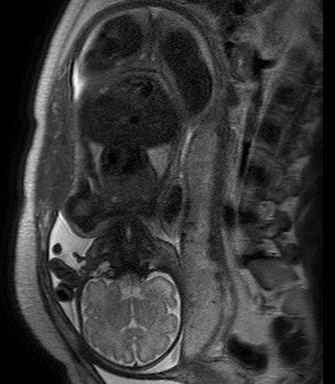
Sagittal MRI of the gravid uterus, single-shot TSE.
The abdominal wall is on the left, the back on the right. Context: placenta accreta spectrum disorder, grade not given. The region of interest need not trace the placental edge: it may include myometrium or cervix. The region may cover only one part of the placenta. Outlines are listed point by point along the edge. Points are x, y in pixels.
Position of the placenta accreta region of interest: outline 223,110 218,243 233,296 231,321 208,356 236,364 246,378 186,381 181,358 186,331 189,154 193,140.
- The region fills about 8% of the picture.
- At its thickest the region measures about 15% of its long extent.